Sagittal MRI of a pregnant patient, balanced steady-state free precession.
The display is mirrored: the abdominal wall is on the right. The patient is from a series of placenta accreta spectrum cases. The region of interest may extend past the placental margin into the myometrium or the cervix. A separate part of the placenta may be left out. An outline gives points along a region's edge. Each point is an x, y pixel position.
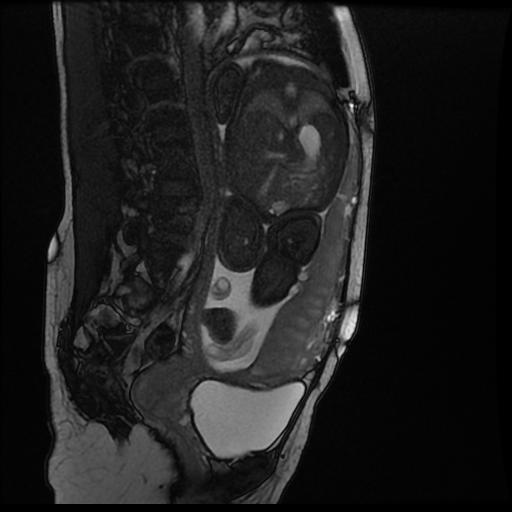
Position of the placenta accreta region of interest: outline (353, 122) (342, 189) (326, 217) (317, 258) (281, 310) (256, 360) (234, 373) (211, 371) (189, 356) (152, 366) (130, 387) (133, 401) (149, 421) (176, 417) (200, 379) (262, 390) (290, 383) (325, 355) (335, 331) (352, 211) (362, 176).
At its thickest the region measures about 15% of its long extent.